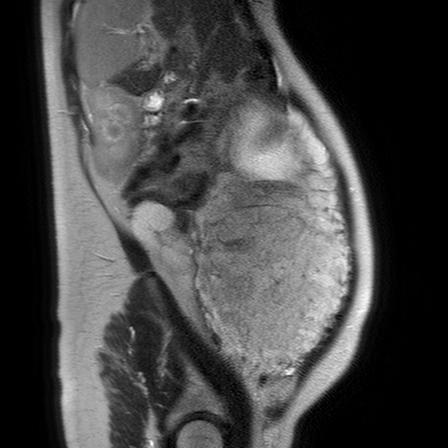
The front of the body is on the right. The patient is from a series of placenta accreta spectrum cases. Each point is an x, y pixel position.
Placental MRI, sagittal, single-shot turbo spin echo.
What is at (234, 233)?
Placenta.
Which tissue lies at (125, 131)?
Maternal kidney.
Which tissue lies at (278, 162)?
Amniotic fluid.
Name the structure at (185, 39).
Maternal bowel.
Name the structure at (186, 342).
Hip bone.